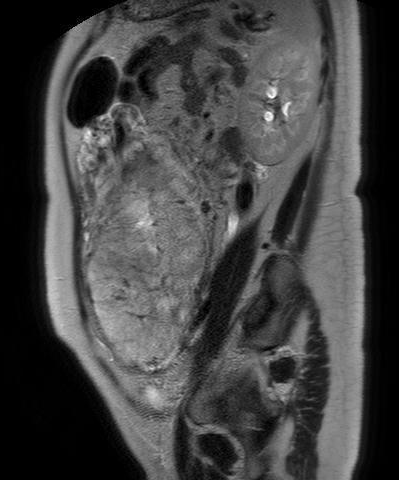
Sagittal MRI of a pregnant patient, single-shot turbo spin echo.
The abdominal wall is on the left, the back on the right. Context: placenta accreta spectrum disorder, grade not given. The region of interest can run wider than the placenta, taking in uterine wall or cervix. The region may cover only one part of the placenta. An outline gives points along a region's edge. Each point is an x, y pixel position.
Placental region of interest: outline (163, 155) (191, 175) (212, 206) (204, 281) (179, 358) (162, 368) (131, 368) (99, 339) (86, 286) (87, 251) (100, 225) (127, 211) (150, 250) (158, 252) (149, 178) (151, 165).
The region is at most about 45% as thick as it is long. From top to bottom the region covers roughly 45% of the picture.